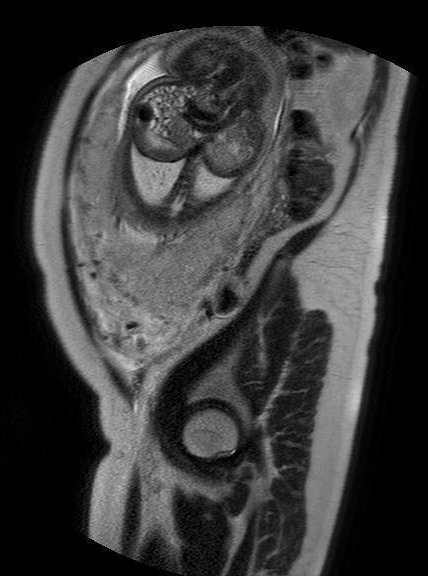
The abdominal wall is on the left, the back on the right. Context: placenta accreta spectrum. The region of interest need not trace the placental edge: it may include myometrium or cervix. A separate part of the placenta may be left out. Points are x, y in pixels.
MRI of the pelvis in pregnancy, sagittal plane.
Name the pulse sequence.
Single-shot turbo spin echo.
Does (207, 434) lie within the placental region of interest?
No, it is outside.
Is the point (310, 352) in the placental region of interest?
No, it is outside.
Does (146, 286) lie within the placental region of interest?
Yes.